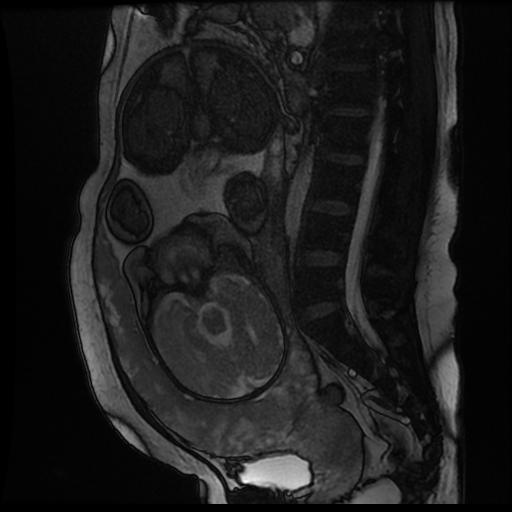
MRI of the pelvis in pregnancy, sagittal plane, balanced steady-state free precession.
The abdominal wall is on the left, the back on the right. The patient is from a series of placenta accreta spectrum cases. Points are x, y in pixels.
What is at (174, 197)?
Amniotic fluid.
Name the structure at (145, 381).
Placenta.
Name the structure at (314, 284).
Maternal vertebral body.